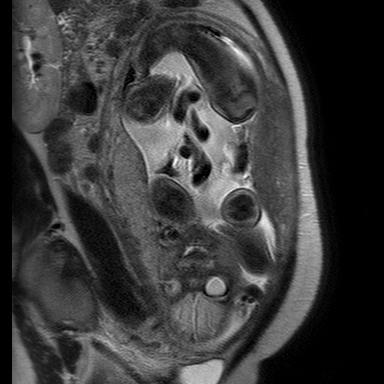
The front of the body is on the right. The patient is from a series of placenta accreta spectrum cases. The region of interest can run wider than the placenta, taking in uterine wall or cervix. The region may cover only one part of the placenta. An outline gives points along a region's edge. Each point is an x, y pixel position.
Placental MRI, sagittal, single-shot TSE.
{"placental region of interest": "outline (110, 109) (100, 120) (97, 151) (103, 197) (129, 261) (145, 286) (154, 315) (158, 317) (162, 309) (154, 263) (155, 224) (146, 203) (143, 164) (140, 152)"}
The region takes up about 4% of the picture's area. From top to bottom the region covers roughly 55% of the picture.